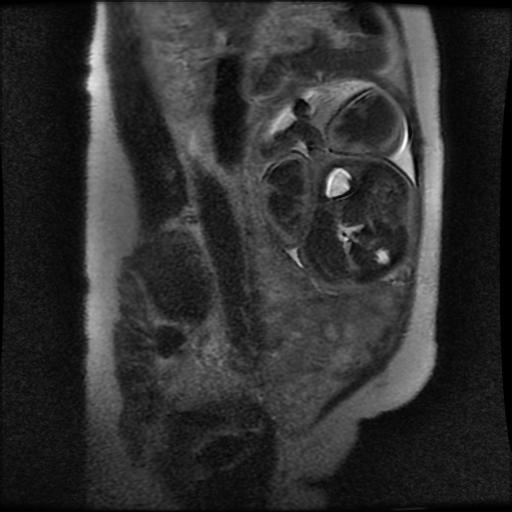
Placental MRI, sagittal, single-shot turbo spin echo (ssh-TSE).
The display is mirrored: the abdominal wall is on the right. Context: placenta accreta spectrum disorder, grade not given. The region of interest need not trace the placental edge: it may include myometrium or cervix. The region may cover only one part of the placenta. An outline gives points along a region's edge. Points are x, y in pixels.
Measurements: The placental region of interest takes up about 5% of the picture's area. It is at most about 45% as thick as it is long.
Placental region of interest: outline 251,215 247,218 260,379 292,392 313,376 330,380 355,375 374,357 390,330 401,305 401,285 385,285 362,294 321,294.